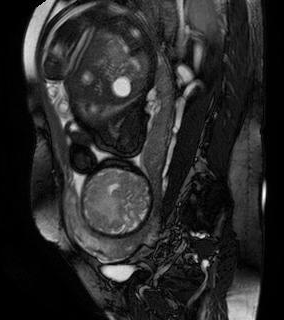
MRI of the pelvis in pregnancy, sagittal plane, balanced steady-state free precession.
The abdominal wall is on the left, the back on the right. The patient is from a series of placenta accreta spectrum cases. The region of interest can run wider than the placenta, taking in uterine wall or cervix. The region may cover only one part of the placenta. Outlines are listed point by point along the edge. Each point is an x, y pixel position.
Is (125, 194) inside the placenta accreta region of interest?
No, it is outside.
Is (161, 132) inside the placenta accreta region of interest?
Yes, it is inside.
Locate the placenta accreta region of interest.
Placenta accreta region of interest: outline 162,58 172,75 175,108 172,134 161,169 157,232 152,244 141,242 132,255 125,259 114,263 104,262 83,248 69,233 64,207 65,193 69,186 77,202 79,214 92,234 123,240 138,234 149,223 153,213 154,190 146,164 145,149 153,118 161,101 155,81.